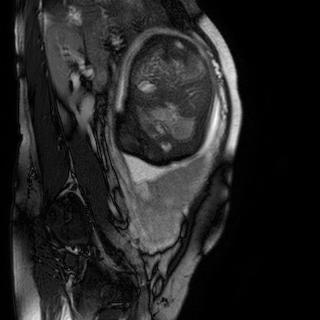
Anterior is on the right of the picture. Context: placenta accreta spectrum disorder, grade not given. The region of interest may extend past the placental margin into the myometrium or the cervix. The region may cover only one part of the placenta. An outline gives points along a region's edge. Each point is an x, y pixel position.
Placental MRI, sagittal, balanced turbo field echo, slices from one side toward the other.
Image 1: placental region of interest, outline 202,157 153,180 124,183 130,232 144,252 162,250 178,236 188,206 208,175.
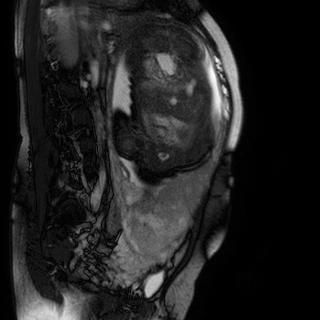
Image 2: region of interest, outline 215,155 208,164 149,189 139,189 114,174 111,179 126,240 133,252 145,257 166,254 180,243 209,185.
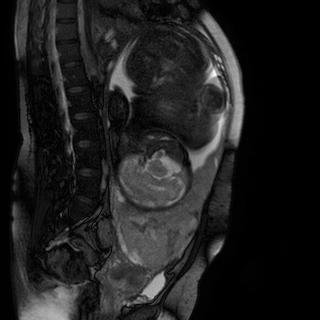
Image 3: region of interest, outline 223,148 210,155 176,208 141,213 119,203 111,194 116,243 98,271 99,279 110,289 140,291 155,272 176,262 199,226.
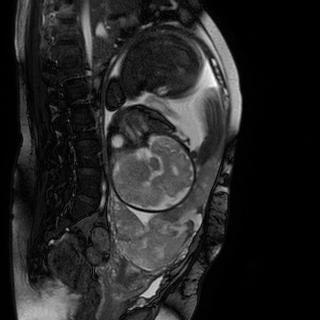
Image 4: region of interest, outline 218,152 200,170 183,205 150,219 146,227 109,190 110,252 102,271 114,294 125,298 142,292 157,275 178,266 186,257 214,183 221,154.
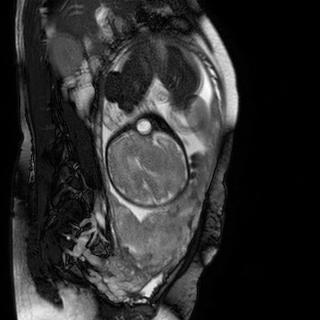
Image 5: region of interest, outline 212,153 203,161 188,192 167,213 151,214 141,224 134,219 127,207 121,206 115,196 108,192 113,242 132,264 148,276 163,270 187,250 215,161.
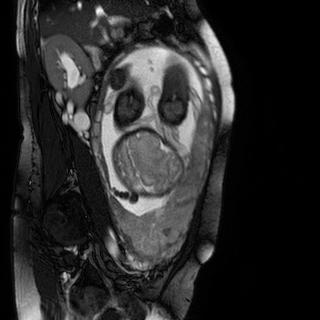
Image 6: region of interest, outline 206,99 197,123 190,168 184,185 159,210 137,217 123,209 109,194 108,196 112,215 124,244 146,260 159,262 172,257 182,246 193,220 208,172 214,138 213,115.
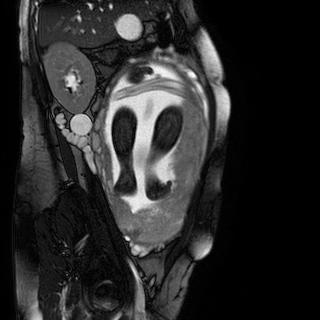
Image 7: region of interest, outline 200,96 192,97 184,103 183,135 174,161 177,189 168,200 156,203 149,211 129,212 129,206 113,191 112,171 106,147 102,144 95,152 97,169 112,215 124,237 136,247 157,247 170,242 181,232 198,184 210,129 208,110.
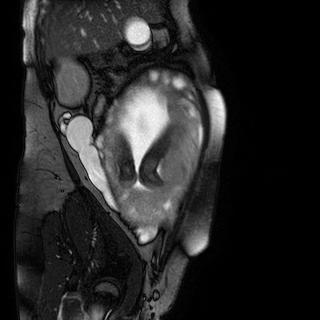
Image 8: region of interest, outline 178,94 170,94 168,113 182,128 179,141 166,155 161,168 164,187 151,192 123,188 112,157 113,135 110,126 104,133 110,183 125,222 136,225 159,224 171,214 189,184 200,153 202,126 197,107 191,100.